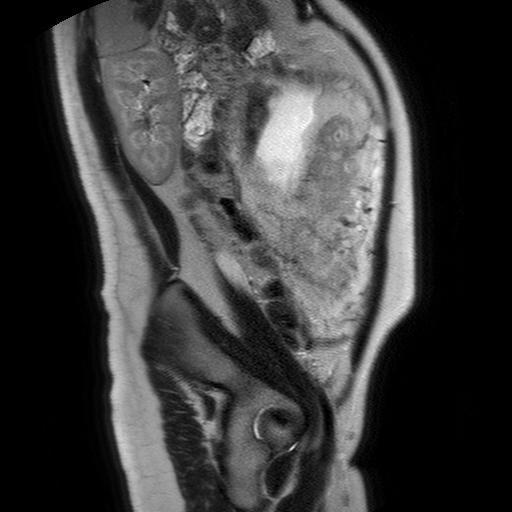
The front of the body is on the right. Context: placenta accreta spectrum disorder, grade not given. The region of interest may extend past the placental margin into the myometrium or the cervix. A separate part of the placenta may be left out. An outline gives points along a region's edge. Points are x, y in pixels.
Sagittal MRI of the gravid uterus, single-shot fast spin echo, slices from one side toward the other.
Image 1: placenta accreta region of interest, outline 346,111 325,112 303,182 289,194 271,187 258,161 244,169 231,147 243,215 278,266 314,342 344,337 365,308 379,242 386,146 362,117.
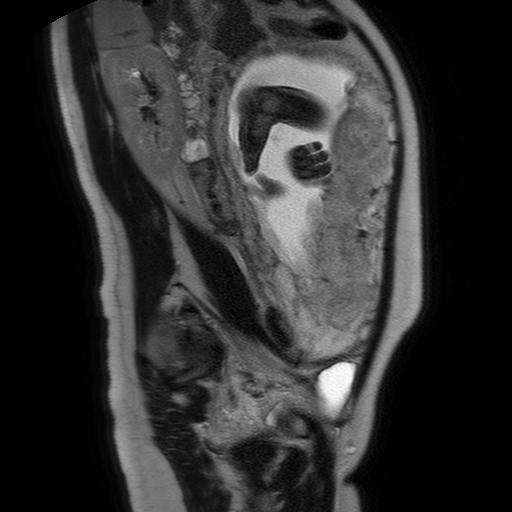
Image 2: region of interest, outline 360,85 332,140 340,166 327,187 325,203 314,201 309,207 313,234 307,239 311,285 306,292 297,288 292,271 260,239 227,165 243,249 263,297 293,326 294,343 289,350 293,363 341,356 360,345 376,324 397,134 390,111.
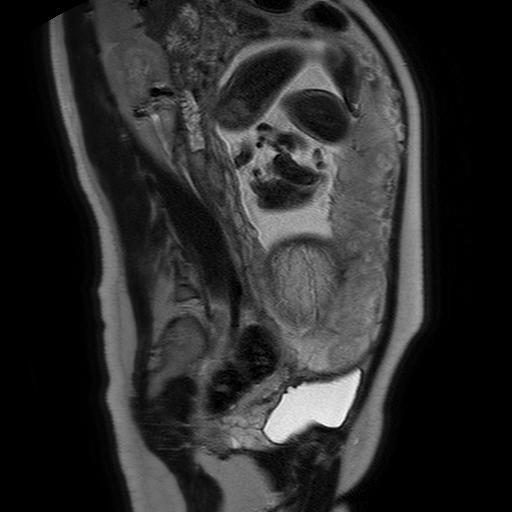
Image 3: region of interest, outline 366,72 362,117 341,162 332,213 347,258 346,287 317,329 294,329 265,308 291,368 310,373 336,373 358,363 380,334 387,307 404,136.
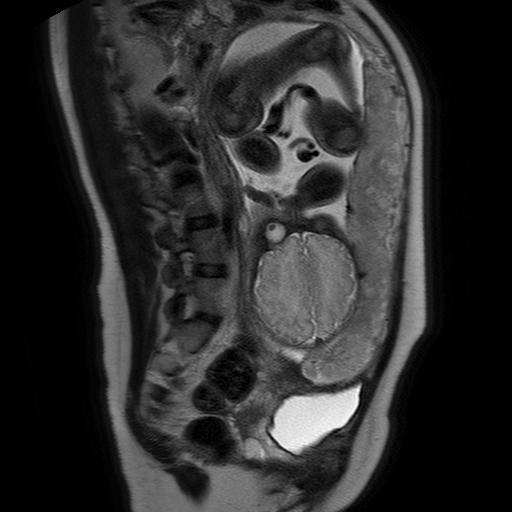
Image 4: region of interest, outline 373,56 364,62 366,133 348,190 350,236 365,292 342,333 307,358 303,372 315,385 340,385 358,374 377,351 389,315 406,189 410,104 403,80.
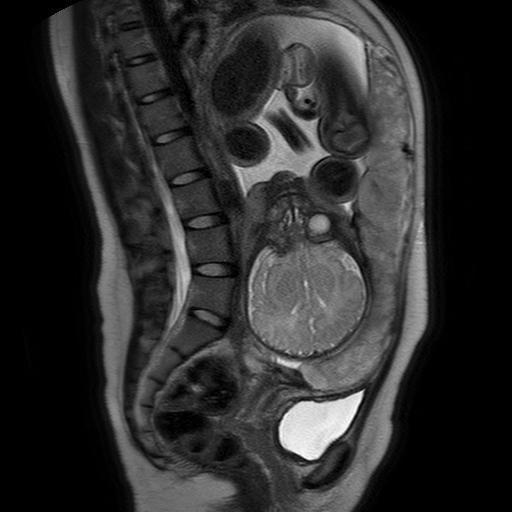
Image 5: region of interest, outline 367,39 373,141 357,195 357,213 362,220 358,230 371,266 372,284 364,328 341,353 319,364 304,363 296,370 281,370 240,355 248,381 241,398 222,420 247,437 292,398 349,391 370,378 388,345 412,214 414,134 400,69 385,50.
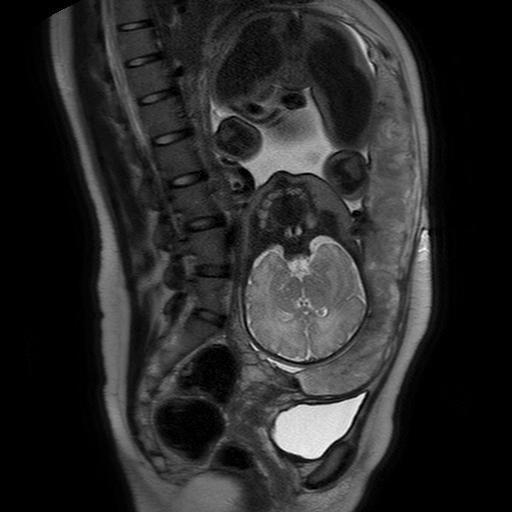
Image 6: region of interest, outline 371,50 378,107 368,148 370,177 363,198 369,216 365,257 375,299 372,319 348,352 326,364 291,374 266,362 252,366 227,407 233,423 252,430 279,404 339,396 362,388 390,353 418,225 421,185 418,141 406,85 390,63.
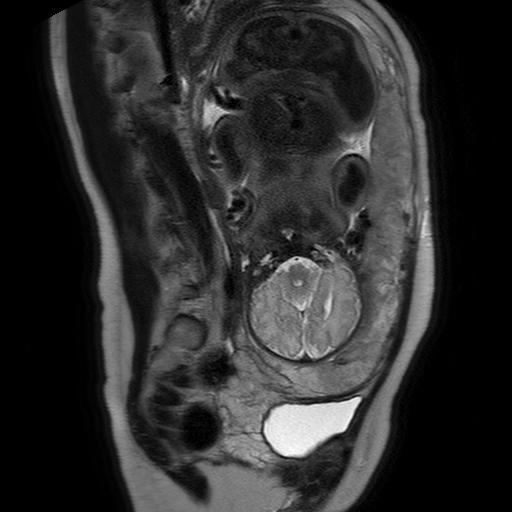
Image 7: region of interest, outline 385,70 372,139 361,332 343,355 317,364 292,365 250,345 255,365 283,396 321,397 353,388 374,375 398,338 414,224 414,153 404,99.
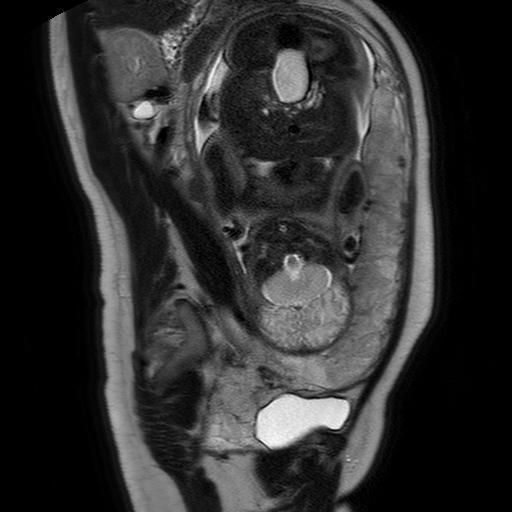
Image 8: region of interest, outline 378,65 374,77 377,88 371,97 372,125 362,146 370,203 361,230 362,255 354,271 353,319 342,342 329,352 310,357 274,350 258,337 287,392 313,397 321,391 363,382 394,329 403,286 413,141 398,88.
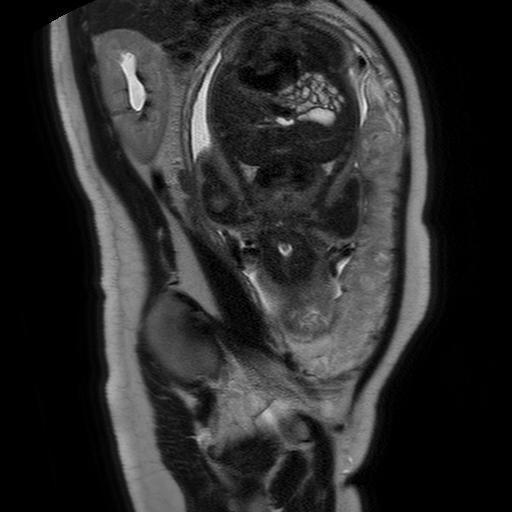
Image 9: region of interest, outline 372,71 365,84 371,105 361,141 369,192 367,211 342,279 344,291 334,330 312,342 293,341 283,331 296,372 311,381 334,380 354,372 369,357 382,331 393,290 393,217 405,162 406,130.
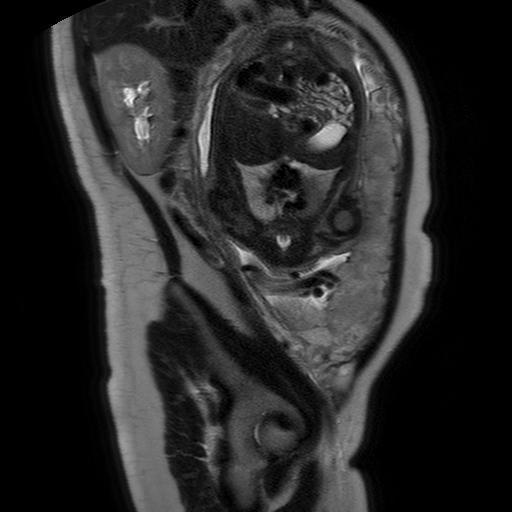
Image 10: region of interest, outline 377,115 364,143 366,225 337,275 329,305 275,298 256,305 289,349 319,368 342,363 371,338 384,321 395,275 403,142 393,124.
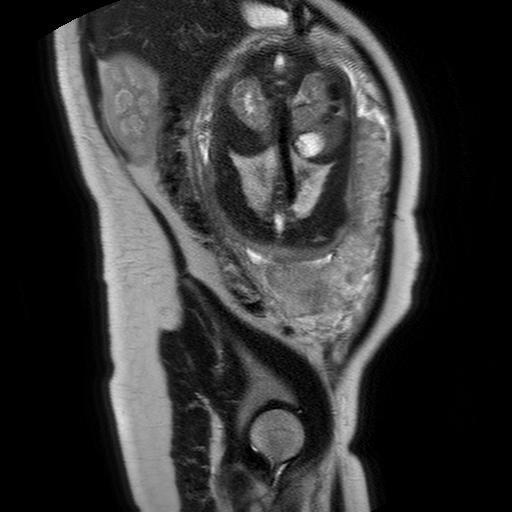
Image 11: region of interest, outline 364,115 355,144 353,224 339,251 322,265 265,268 252,261 268,304 309,344 358,326 373,297 392,181 391,146.
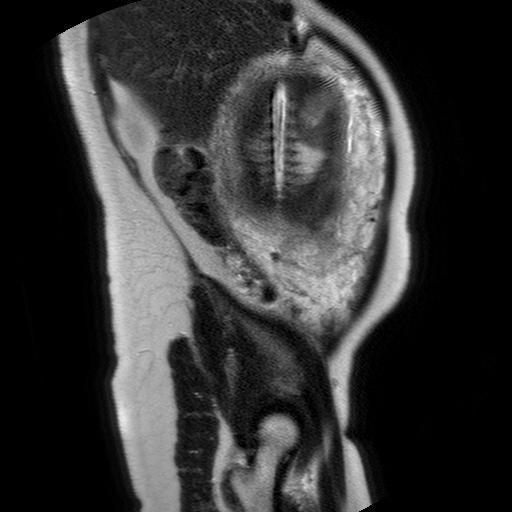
Image 12: region of interest, outline 358,95 339,235 279,242 239,217 250,253 275,288 308,315 342,313 372,246 385,179 382,130 368,100.